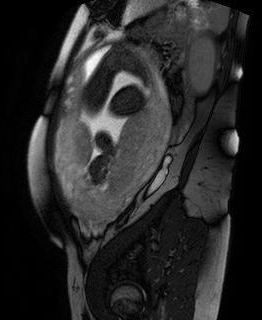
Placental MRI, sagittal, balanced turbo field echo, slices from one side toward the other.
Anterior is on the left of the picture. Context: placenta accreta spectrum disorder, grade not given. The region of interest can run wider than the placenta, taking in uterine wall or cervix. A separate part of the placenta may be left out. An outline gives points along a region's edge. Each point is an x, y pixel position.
Image 1: region of interest for placenta accreta, outline 160,85 169,109 167,144 144,188 116,220 105,225 95,223 64,202 54,177 54,139 59,126 75,119 86,127 91,150 84,165 85,175 104,193 126,123 151,105.
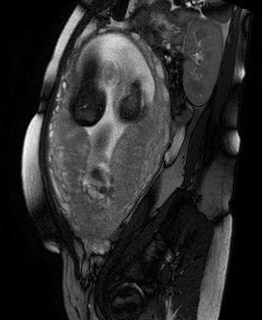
Image 2: region of interest, outline 157,101 170,106 170,142 163,163 112,234 108,249 104,253 90,251 68,222 50,183 47,137 54,114 62,105 74,123 87,131 81,187 89,199 103,202 111,193 116,145 142,117 146,106.
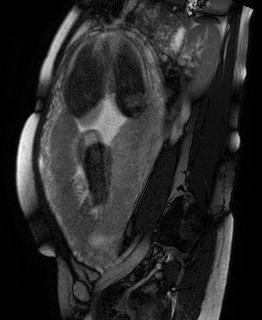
Image 3: region of interest, outline 156,99 162,100 163,110 160,150 112,260 97,270 76,259 45,193 39,152 46,122 63,109 77,128 79,133 72,143 74,168 67,184 77,205 85,201 88,215 97,220 108,213 113,198 117,133 127,122 140,118.
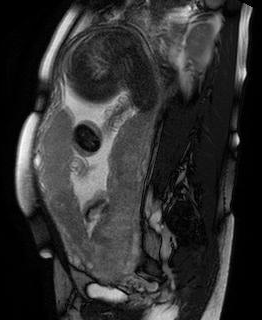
Image 4: region of interest, outline 158,105 143,185 139,256 134,269 119,284 109,287 67,259 65,244 37,187 33,156 37,132 53,112 66,109 72,127 69,179 84,231 91,238 109,199 109,159 122,125 133,115.
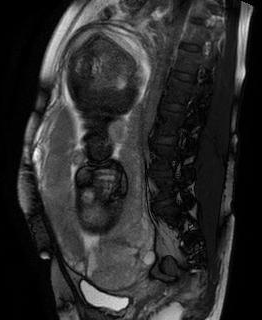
Image 5: region of interest, outline 63,103 74,128 69,175 72,209 88,257 112,235 130,194 130,176 121,151 130,133 133,110 141,105 140,142 155,259 142,279 121,291 106,291 67,265 46,215 30,158 36,133 52,108.
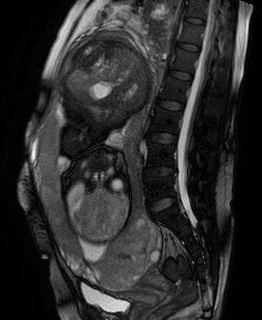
Image 6: region of interest, outline 52,99 55,101 57,119 57,176 60,198 67,225 76,237 83,256 91,261 97,261 109,252 130,220 133,193 124,151 123,130 145,108 149,108 139,140 143,160 141,188 147,214 162,232 161,253 156,268 172,286 170,293 161,302 146,304 97,288 72,273 61,255 43,207 29,151 30,142.
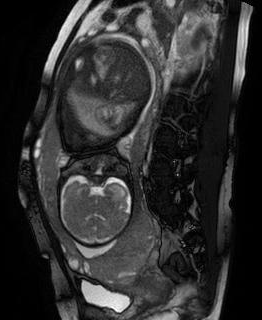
Image 7: region of interest, outline 52,110 62,146 55,164 56,216 61,229 87,260 97,258 109,250 126,232 135,203 132,142 148,114 152,115 141,177 146,203 161,231 157,265 171,285 167,298 162,303 149,302 138,293 123,292 106,286 92,277 76,272 68,265 43,207 35,175 33,147.
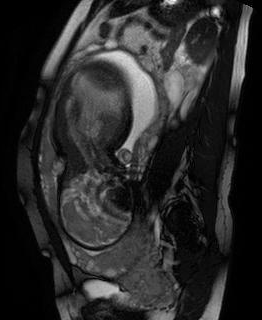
Image 8: region of interest, outline 43,138 54,157 50,171 54,183 56,211 68,241 89,256 98,256 109,252 123,240 137,216 144,221 149,241 140,263 119,278 88,274 69,260 61,237 48,214 39,184 38,150.